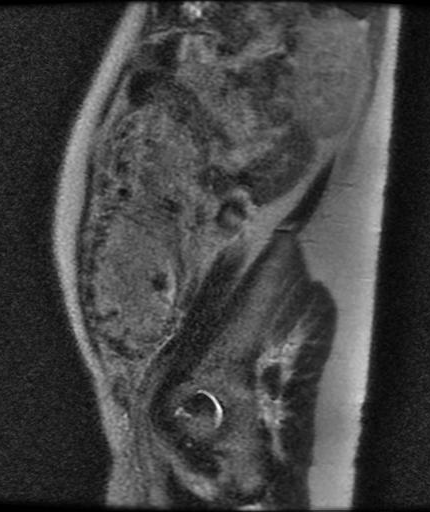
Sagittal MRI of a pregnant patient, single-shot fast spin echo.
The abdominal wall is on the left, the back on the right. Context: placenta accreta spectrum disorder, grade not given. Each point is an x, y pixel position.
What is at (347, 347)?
Subcutaneous fat.
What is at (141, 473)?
Hip or thigh muscle.
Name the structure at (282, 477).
Gluteal muscle.
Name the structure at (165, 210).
Placenta.
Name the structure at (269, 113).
Maternal bowel.